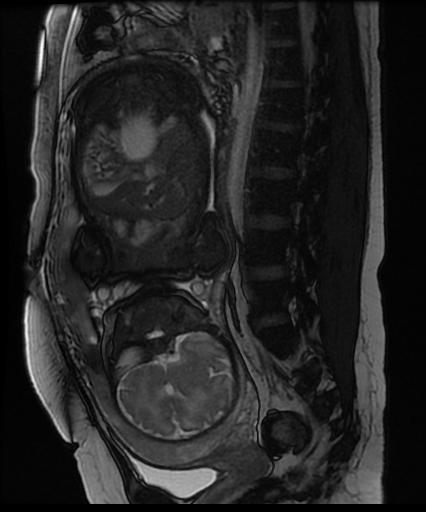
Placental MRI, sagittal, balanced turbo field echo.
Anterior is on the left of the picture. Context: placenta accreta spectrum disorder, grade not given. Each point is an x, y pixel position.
Maternal vertebral body: (272, 150).
Fetal trunk: (114, 168) and (176, 193).
Fetal brain: (143, 399).
Subcutaneous fat: (105, 477).